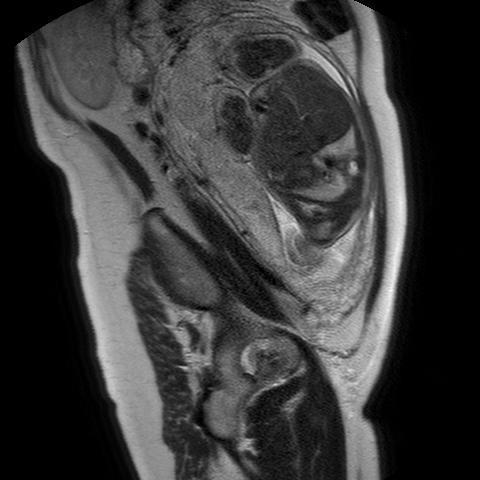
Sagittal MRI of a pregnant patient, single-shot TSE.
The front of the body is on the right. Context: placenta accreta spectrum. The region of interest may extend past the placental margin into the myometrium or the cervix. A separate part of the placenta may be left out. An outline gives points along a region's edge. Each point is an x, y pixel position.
The region of interest for placenta accreta takes up about 6% of the picture's area.
{"region of interest for placenta accreta": "outline (240, 11) (219, 14) (174, 41) (155, 69) (152, 115) (183, 174) (287, 287) (281, 239) (262, 189) (245, 161) (210, 128) (219, 42) (278, 24) (261, 12)"}